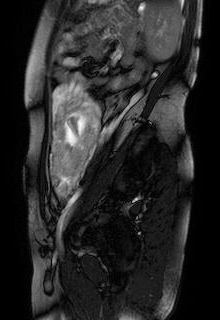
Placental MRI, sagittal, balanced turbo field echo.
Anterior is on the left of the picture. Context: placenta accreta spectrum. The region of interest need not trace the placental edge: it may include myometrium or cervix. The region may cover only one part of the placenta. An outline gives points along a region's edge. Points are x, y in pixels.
- From top to bottom the placenta accreta region of interest covers roughly 30% of the picture.
- It takes up about 4% of the picture's area.
Placenta accreta region of interest: outline (61, 103) (63, 107) (62, 131) (64, 141) (67, 141) (71, 146) (79, 138) (86, 126) (87, 117) (84, 114) (84, 107) (94, 105) (97, 106) (99, 112) (98, 137) (95, 149) (77, 184) (64, 201) (58, 197) (53, 188) (49, 159) (54, 122).